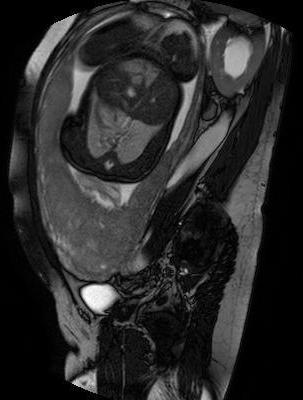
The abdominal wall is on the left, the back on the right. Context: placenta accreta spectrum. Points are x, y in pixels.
MRI of the pelvis in pregnancy, sagittal plane, balanced turbo field echo.
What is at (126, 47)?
Fetal limb.
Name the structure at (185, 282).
Maternal bowel.
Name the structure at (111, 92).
Fetal trunk.
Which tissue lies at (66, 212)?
Placenta.
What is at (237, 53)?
Maternal kidney.